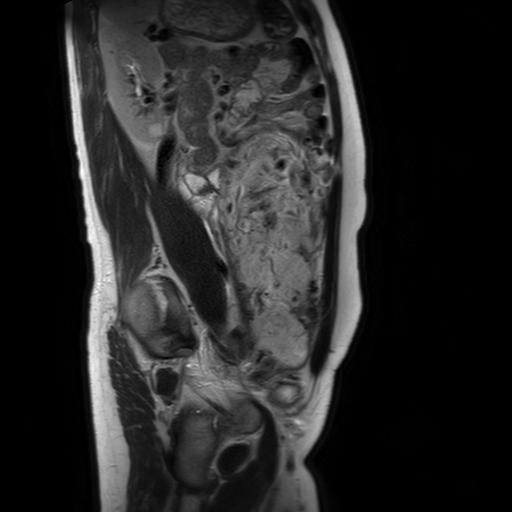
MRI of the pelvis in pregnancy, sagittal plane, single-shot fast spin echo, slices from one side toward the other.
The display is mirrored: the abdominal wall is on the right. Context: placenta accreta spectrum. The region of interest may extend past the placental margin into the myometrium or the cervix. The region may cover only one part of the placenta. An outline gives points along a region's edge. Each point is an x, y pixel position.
Image 1: region of interest for placenta accreta, outline 280,134 231,158 219,211 257,345 272,363 300,365 314,334 321,248 308,163.
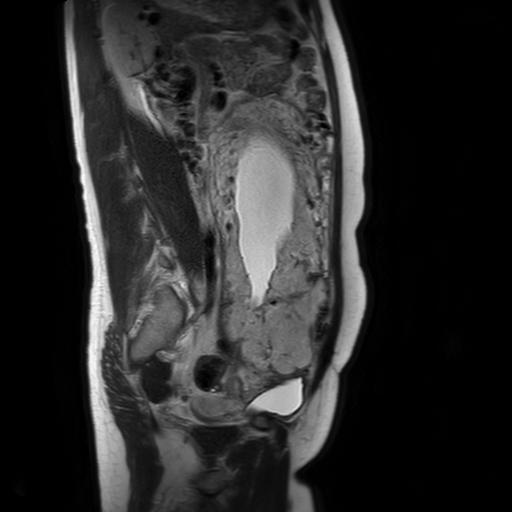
Image 2: region of interest, outline 310,177 298,181 292,237 276,261 267,298 256,308 249,308 232,203 225,219 222,329 238,350 230,385 249,398 306,370 326,320 330,223.
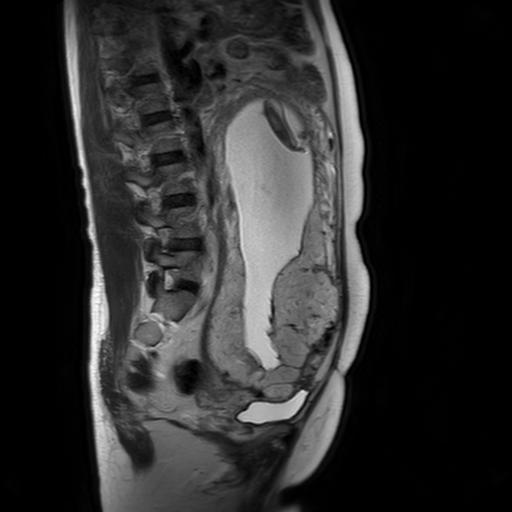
Image 3: region of interest, outline 321,186 301,232 301,255 281,270 274,295 273,337 291,368 267,372 242,350 244,273 234,235 223,252 198,341 204,374 198,403 213,413 288,400 305,387 332,344 339,286 334,215.
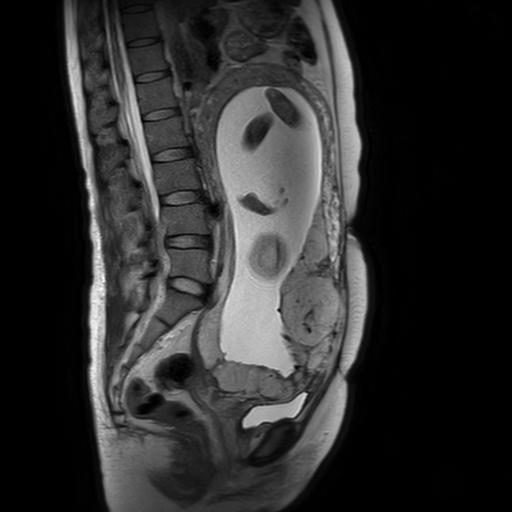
Image 4: region of interest, outline 328,195 320,201 300,259 284,283 278,310 297,369 287,379 266,368 241,367 224,360 218,350 217,322 226,292 228,261 215,299 200,314 194,334 199,375 193,384 202,407 224,414 291,396 319,373 338,335 342,305 336,203.
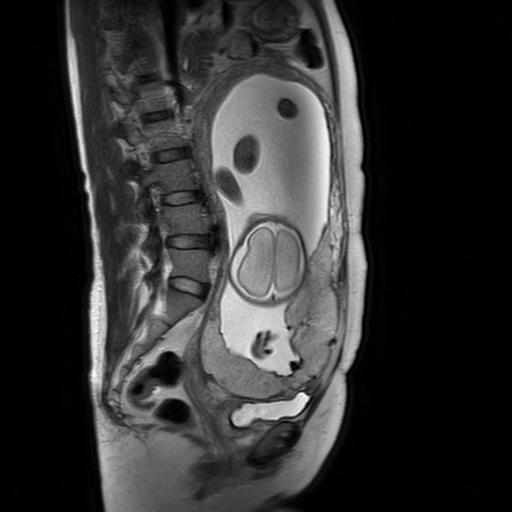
Image 5: region of interest, outline 341,210 325,230 286,317 301,360 295,371 282,378 253,370 251,362 227,349 217,304 225,266 205,310 202,330 188,351 192,390 208,412 224,411 243,401 287,399 326,362 338,321 344,234.
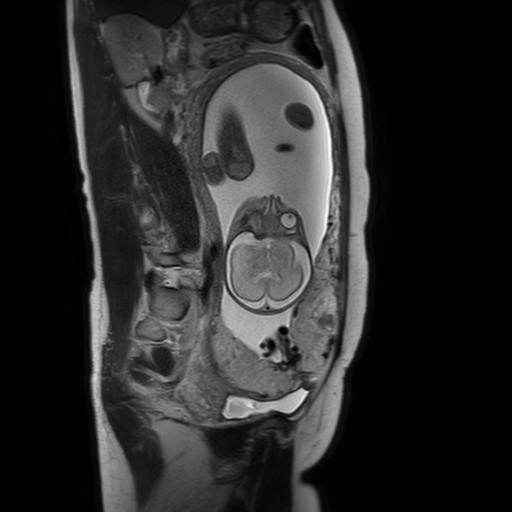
Image 6: region of interest, outline 335,231 291,319 300,357 292,367 262,360 231,334 219,314 219,289 182,384 196,416 212,417 231,393 264,397 288,392 315,374 336,339 339,269.
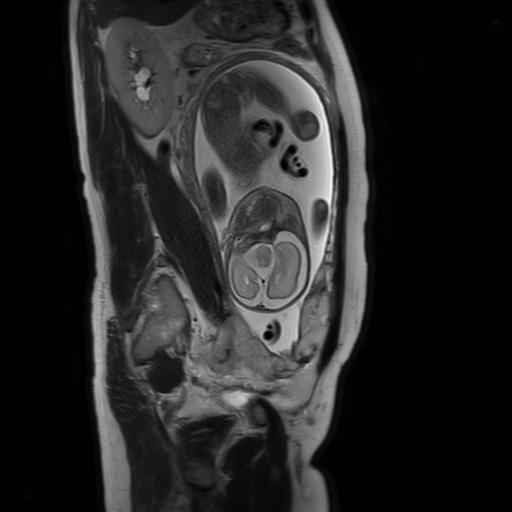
Image 7: region of interest, outline 327,263 308,292 302,312 301,335 294,350 289,355 272,354 233,309 211,358 214,377 240,382 283,380 309,358 329,325.